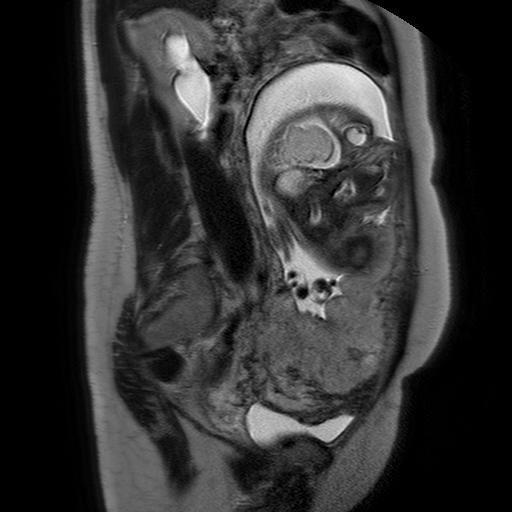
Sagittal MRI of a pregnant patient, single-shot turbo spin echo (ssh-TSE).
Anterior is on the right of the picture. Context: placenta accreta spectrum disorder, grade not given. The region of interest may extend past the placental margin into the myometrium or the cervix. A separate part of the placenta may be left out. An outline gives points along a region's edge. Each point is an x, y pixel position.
Position of the placental region of interest: outline 403,180 384,222 378,261 370,271 341,278 346,295 328,302 327,319 295,310 281,263 269,250 265,296 236,324 232,385 244,404 260,399 304,424 365,404 402,293 408,251.
- From top to bottom the region covers roughly 50% of the picture.